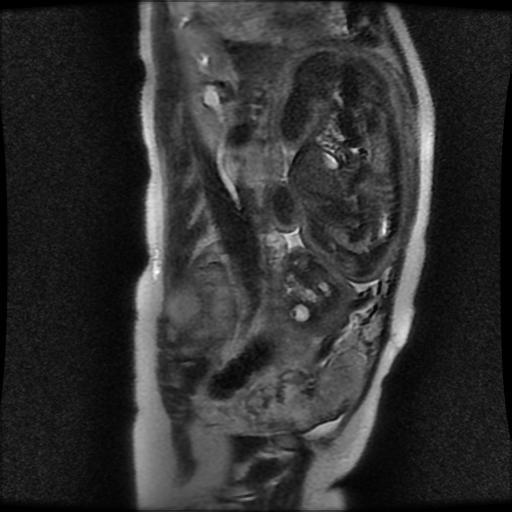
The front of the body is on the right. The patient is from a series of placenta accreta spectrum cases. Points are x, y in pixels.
Sagittal MRI of the gravid uterus, single-shot fast spin echo.
Maternal kidney: (213, 124).
Fetal limb: (282, 203) and (364, 263).
Fetal trunk: (335, 209).
Placenta: (340, 370).
Subcutaneous fat: (152, 425) and (162, 482).